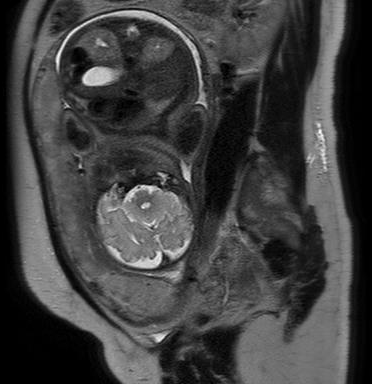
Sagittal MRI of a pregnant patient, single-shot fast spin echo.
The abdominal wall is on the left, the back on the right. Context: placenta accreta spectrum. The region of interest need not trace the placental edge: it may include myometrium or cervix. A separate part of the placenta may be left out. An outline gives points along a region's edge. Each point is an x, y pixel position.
- The region of interest for placenta accreta takes up about 7% of the picture's area.
- It spans about 75% of the picture's height.
Region of interest for placenta accreta: outline 58,40 52,63 60,104 59,137 76,163 91,245 112,270 124,276 149,277 180,287 178,309 162,319 138,323 104,304 81,278 68,256 57,224 32,112 39,69 49,47.